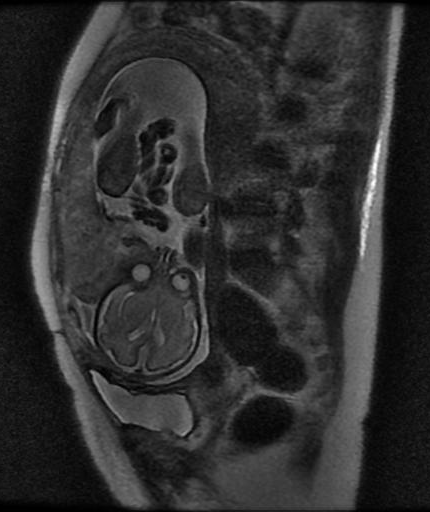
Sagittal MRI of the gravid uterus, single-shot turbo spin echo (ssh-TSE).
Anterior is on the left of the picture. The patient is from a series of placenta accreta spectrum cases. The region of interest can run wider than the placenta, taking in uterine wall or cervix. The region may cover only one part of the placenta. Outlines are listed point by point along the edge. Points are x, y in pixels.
The placenta accreta region of interest spans about 25% of the picture's height.
Position of the placenta accreta region of interest: outline 91,179 112,224 129,243 151,251 151,261 134,261 115,287 95,298 78,295 61,278 52,217 58,186.